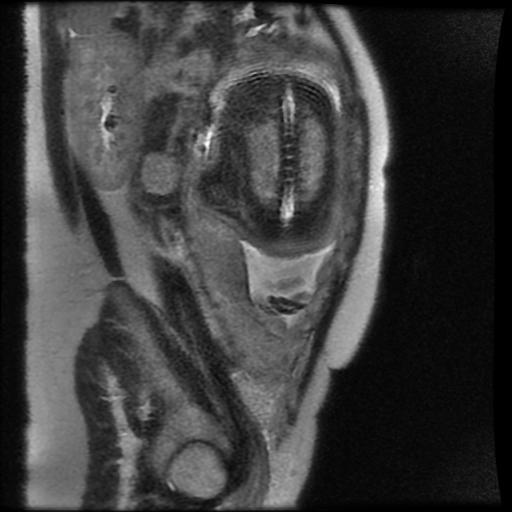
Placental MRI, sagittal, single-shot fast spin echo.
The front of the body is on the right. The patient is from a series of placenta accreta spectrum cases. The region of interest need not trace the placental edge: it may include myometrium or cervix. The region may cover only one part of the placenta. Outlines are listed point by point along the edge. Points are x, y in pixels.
Measurements: The region of interest for placenta accreta fills about 4% of the picture.
Region of interest for placenta accreta: outline 189,171 186,216 196,283 220,339 246,371 273,377 292,374 354,239 353,212 343,242 319,276 312,307 286,330 283,317 267,314 248,301 239,241 198,213.